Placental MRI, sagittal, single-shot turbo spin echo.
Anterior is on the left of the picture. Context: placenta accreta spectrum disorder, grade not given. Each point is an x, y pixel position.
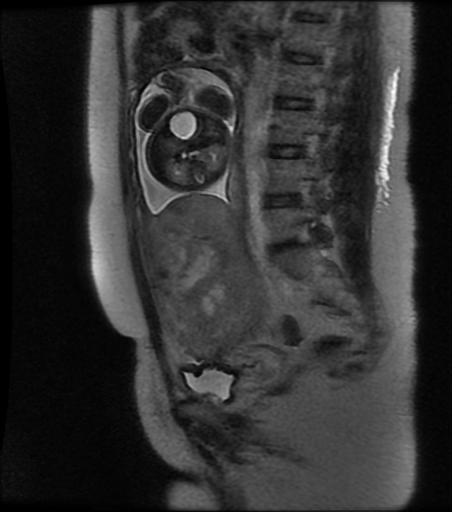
Position of the maternal vertebral body: (312, 37).
Position of the fetal trunk: (184, 126).
Position of the subcutaneous fat: (391, 378).